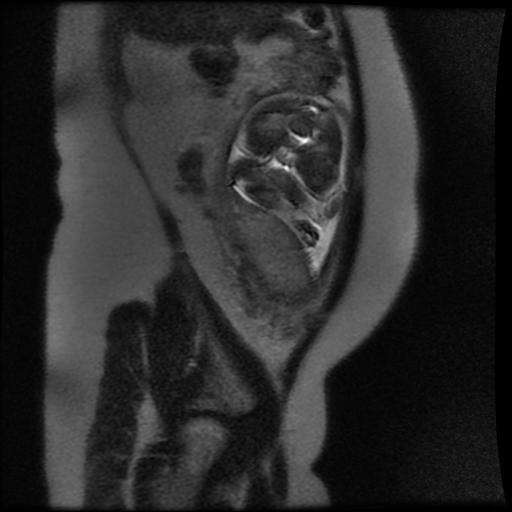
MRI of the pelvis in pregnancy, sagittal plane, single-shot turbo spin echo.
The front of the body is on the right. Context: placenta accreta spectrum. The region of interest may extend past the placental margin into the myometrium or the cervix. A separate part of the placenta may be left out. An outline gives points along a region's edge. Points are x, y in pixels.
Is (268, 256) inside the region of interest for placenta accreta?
Yes, it lies within the region.
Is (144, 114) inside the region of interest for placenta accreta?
No, it is outside.
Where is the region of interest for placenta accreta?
Region of interest for placenta accreta: outline 222,187 213,187 243,272 266,302 298,305 312,287 285,226.